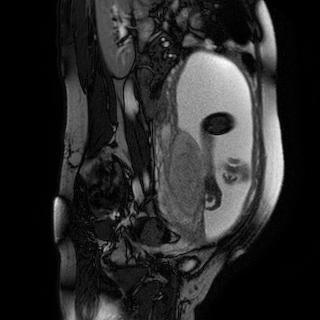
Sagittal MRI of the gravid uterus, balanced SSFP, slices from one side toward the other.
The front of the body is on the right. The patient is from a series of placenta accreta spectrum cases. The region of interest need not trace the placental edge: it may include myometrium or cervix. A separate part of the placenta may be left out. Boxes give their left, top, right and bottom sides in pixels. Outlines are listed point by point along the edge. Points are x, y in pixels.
Image 1: placenta accreta region of interest, box left=154, top=127, right=206, bottom=246.
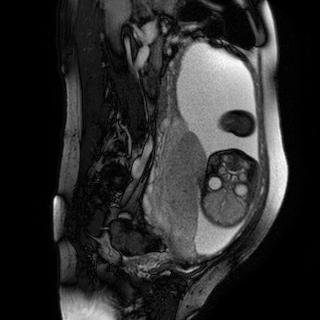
Image 2: region of interest, box left=141, top=127, right=204, bottom=264.
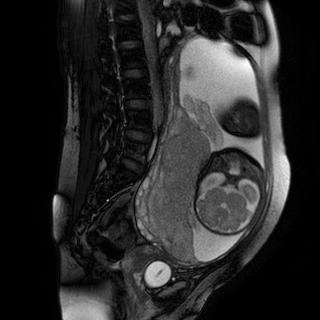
Image 3: region of interest, outline (169, 102) (155, 156) (133, 201) (136, 221) (148, 242) (131, 248) (121, 258) (123, 271) (136, 270) (150, 260) (163, 260) (176, 267) (200, 266) (205, 261) (194, 257) (186, 206) (191, 185) (210, 150) (203, 132) (180, 107).
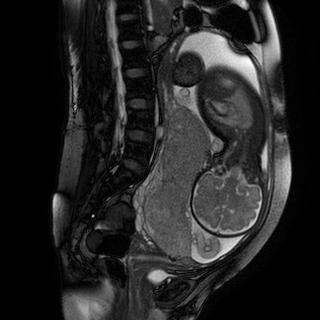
Image 4: region of interest, box left=127, top=106, right=210, bottom=271.
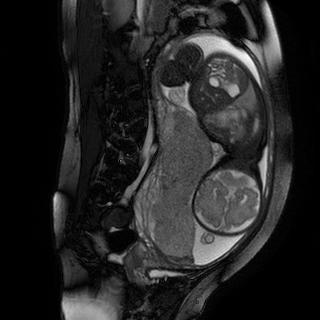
Image 5: region of interest, outline (153, 98) (157, 149) (131, 200) (133, 222) (141, 237) (123, 257) (137, 268) (194, 268) (189, 196) (200, 172) (211, 161) (210, 141) (184, 110).
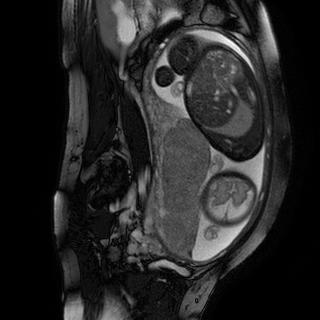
Image 6: region of interest, box left=142, top=119, right=209, bottom=262.
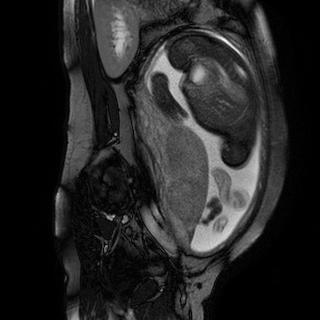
Image 7: region of interest, box left=137, top=125, right=206, bottom=244.
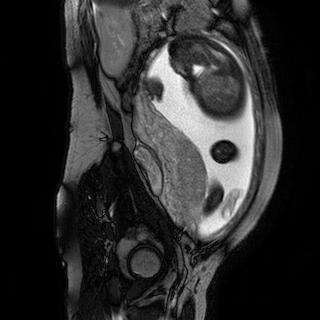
Image 8: region of interest, outline (181, 134) (144, 144) (155, 152) (162, 165) (163, 184) (158, 198) (180, 228) (190, 235) (196, 226) (202, 205) (205, 169) (195, 146).